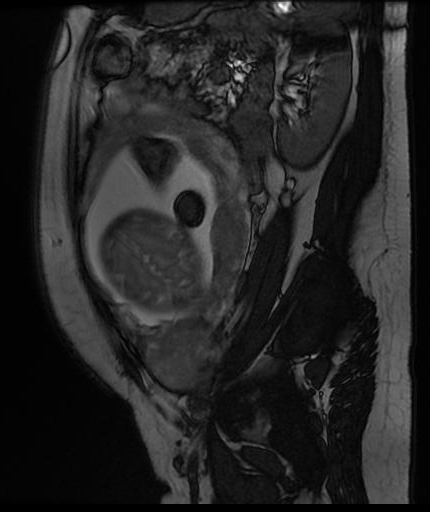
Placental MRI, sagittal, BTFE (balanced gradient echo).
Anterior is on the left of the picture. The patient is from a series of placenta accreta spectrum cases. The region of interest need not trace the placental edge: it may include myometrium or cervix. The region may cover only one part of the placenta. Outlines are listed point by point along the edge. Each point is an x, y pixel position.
Region of interest for placenta accreta: outline (193, 120) (221, 129) (240, 151) (251, 211) (219, 378) (188, 394) (165, 382) (138, 351) (101, 289) (144, 328) (194, 314) (207, 297) (219, 195) (214, 175) (183, 138) (180, 127).
The region fills about 6% of the picture. At its thickest the region measures about 25% of its long extent.